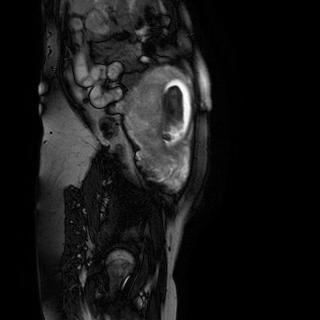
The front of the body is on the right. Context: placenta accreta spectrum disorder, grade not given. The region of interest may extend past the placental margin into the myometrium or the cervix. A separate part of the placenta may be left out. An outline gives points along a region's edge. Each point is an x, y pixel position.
Sagittal MRI of the gravid uterus, balanced turbo field echo.
At its thickest the region of interest for placenta accreta measures about 30% of its long extent.
Position of the region of interest for placenta accreta: outline 169,66 157,66 150,70 128,93 123,123 126,135 142,147 136,153 136,164 149,171 148,179 177,189 186,176 189,163 190,123 184,138 174,147 165,148 162,145 159,138 160,92 167,80 190,77 182,69 179,72.